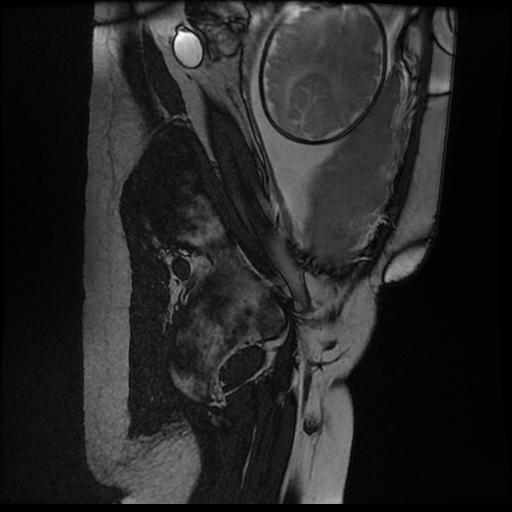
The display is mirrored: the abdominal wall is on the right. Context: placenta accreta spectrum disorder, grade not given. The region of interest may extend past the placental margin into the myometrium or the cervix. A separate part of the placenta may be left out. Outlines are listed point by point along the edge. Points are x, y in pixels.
MRI of the pelvis in pregnancy, sagittal plane, balanced steady-state free precession.
{"placenta accreta region of interest": "outline 393,66 379,101 318,172 307,241 330,264 362,257 389,204 410,125 409,94"}
The region takes up about 4% of the picture's area. At its thickest the region measures about 35% of its long extent.